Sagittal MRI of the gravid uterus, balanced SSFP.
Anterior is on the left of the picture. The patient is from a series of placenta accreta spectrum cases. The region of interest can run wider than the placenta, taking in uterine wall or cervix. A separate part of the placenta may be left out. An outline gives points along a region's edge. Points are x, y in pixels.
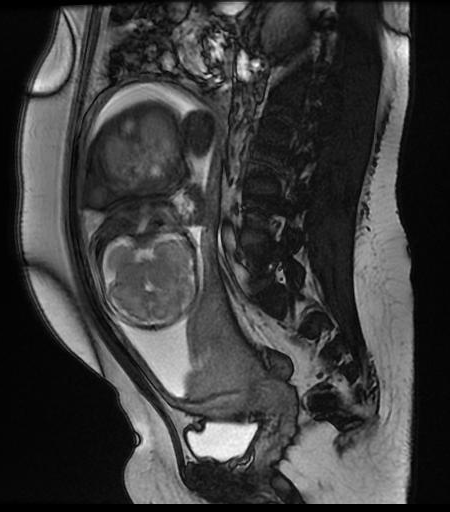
Placenta accreta region of interest: outline (207, 234) (216, 246) (219, 280) (233, 321) (262, 371) (253, 399) (239, 412) (222, 418) (184, 410) (190, 398) (193, 364) (190, 331) (207, 287) (201, 252).
The region spans about 35% of the picture's height.